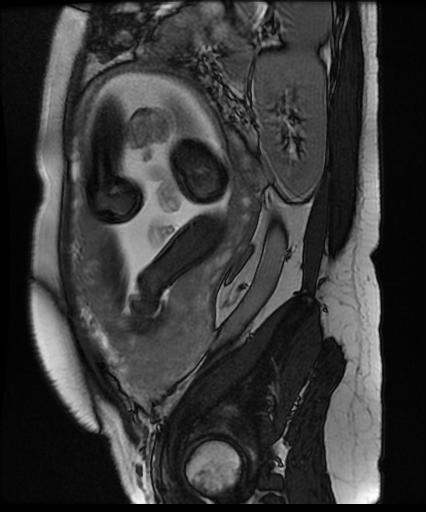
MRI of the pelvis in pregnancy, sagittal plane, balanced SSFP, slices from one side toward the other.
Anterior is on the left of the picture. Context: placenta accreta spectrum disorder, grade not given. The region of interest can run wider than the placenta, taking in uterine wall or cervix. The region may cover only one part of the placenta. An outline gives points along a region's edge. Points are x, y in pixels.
Image 1: placenta accreta region of interest, outline 79,179 88,215 104,229 115,248 121,283 119,314 126,326 139,334 158,326 172,292 219,249 243,188 248,219 237,250 218,276 212,342 192,369 150,400 131,394 112,372 78,310 70,229.
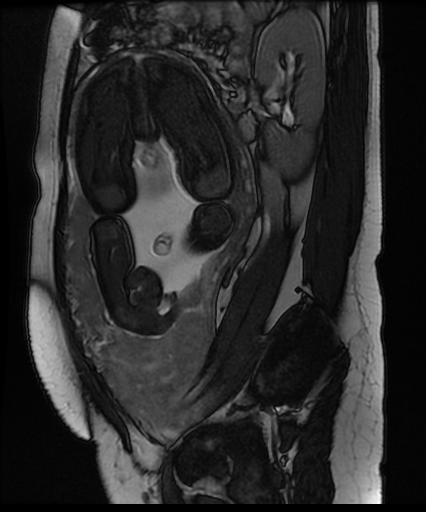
Image 2: region of interest, outline 78,190 92,289 100,313 115,330 140,337 164,336 179,326 205,277 213,274 213,337 202,354 184,416 175,431 156,432 117,401 77,331 64,283 67,211 70,192.
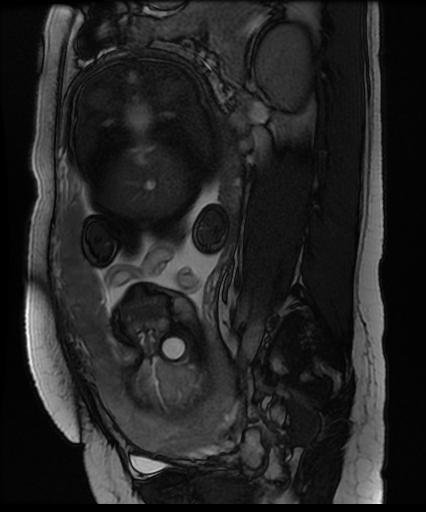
Image 3: region of interest, outline 67,167 78,185 77,245 102,306 107,346 125,396 142,414 187,416 208,403 213,392 212,311 235,365 235,396 217,439 190,455 168,458 132,447 83,367 62,313 50,263 55,211.
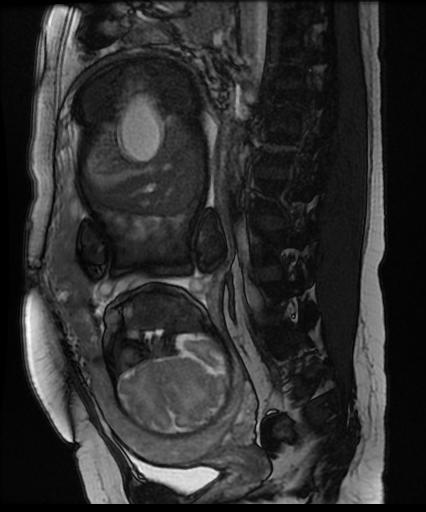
Image 4: region of interest, outline 60,145 70,188 76,257 90,293 91,325 109,387 119,408 141,431 159,437 185,440 204,435 230,406 230,350 248,380 255,406 256,445 268,459 268,476 259,476 236,466 155,463 118,442 109,431 100,406 69,350 66,323 46,289 44,271 58,182.
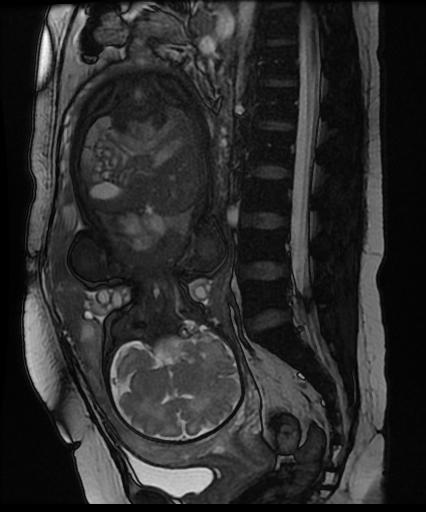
Image 5: region of interest, outline 66,180 69,190 69,230 63,246 64,263 69,279 79,292 88,319 97,323 108,401 123,427 135,436 169,447 205,444 238,420 246,411 250,397 255,391 256,421 271,453 271,465 262,471 240,473 220,464 184,468 149,464 136,457 113,436 86,384 73,347 57,316 47,280 47,240.
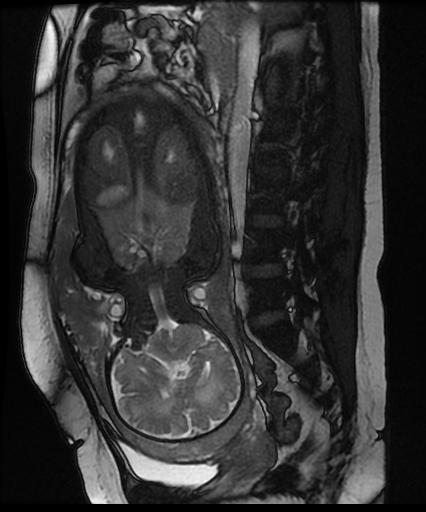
Image 6: region of interest, outline 69,189 75,226 69,246 71,279 96,301 102,316 103,382 117,418 141,437 163,443 184,443 212,436 219,433 238,411 244,399 247,375 260,408 266,436 259,461 217,456 201,462 163,462 131,446 107,418 53,304 50,261 58,215.
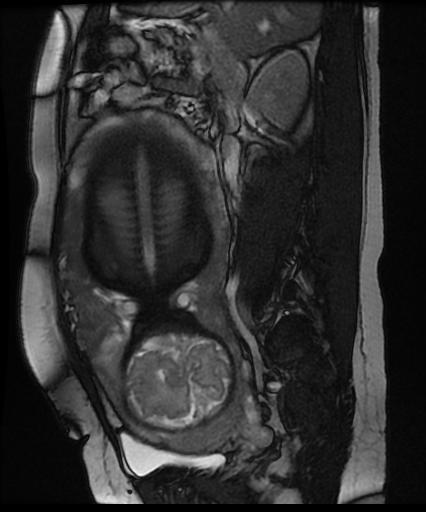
Image 7: region of interest, outline 77,187 75,225 82,257 94,290 118,324 117,376 122,399 135,422 148,430 161,432 190,431 203,426 229,404 234,390 233,352 224,336 195,303 198,275 214,248 213,199 221,205 226,221 225,293 239,333 249,377 251,405 270,433 261,444 222,452 181,454 124,428 83,351 69,313 62,267 61,222 71,190.
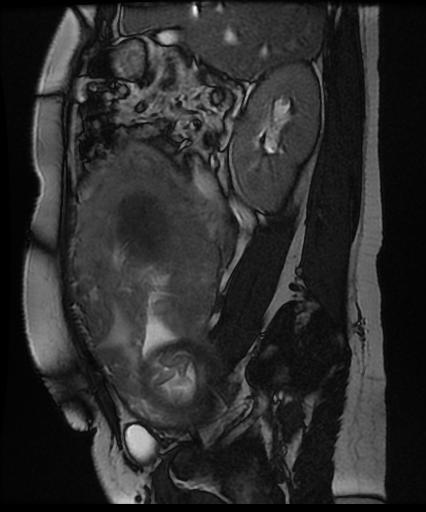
Image 8: region of interest, outline 141,147 197,189 234,234 205,341 172,328 145,301 143,390 157,402 184,407 207,387 208,406 198,422 182,425 147,421 121,404 73,307 70,224 83,192 113,151.
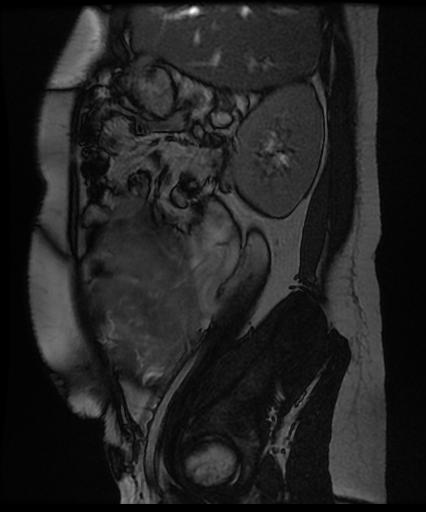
Image 9: region of interest, outline 143,206 179,242 194,310 181,362 154,382 127,375 98,344 89,298 93,249 115,218.
The region is largest on image 8.